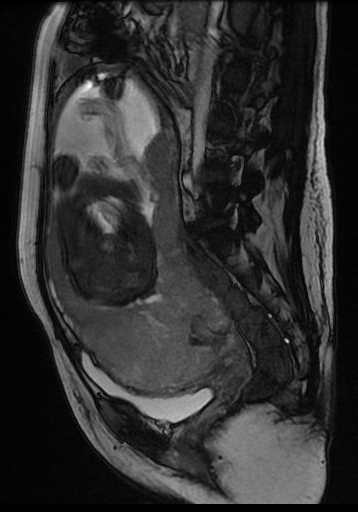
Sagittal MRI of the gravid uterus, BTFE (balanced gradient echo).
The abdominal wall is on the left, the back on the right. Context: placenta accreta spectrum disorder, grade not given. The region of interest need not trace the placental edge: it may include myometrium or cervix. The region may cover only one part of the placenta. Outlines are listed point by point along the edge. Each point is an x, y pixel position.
From top to bottom the region of interest for placenta accreta covers roughly 55% of the picture. It takes up about 12% of the picture's area.
Region of interest for placenta accreta: outline 171,117 179,142 181,241 193,270 225,310 251,358 243,380 223,395 210,385 173,397 128,392 102,371 56,309 49,291 49,211 53,211 58,226 66,282 84,299 97,308 129,307 156,291 160,257 148,149.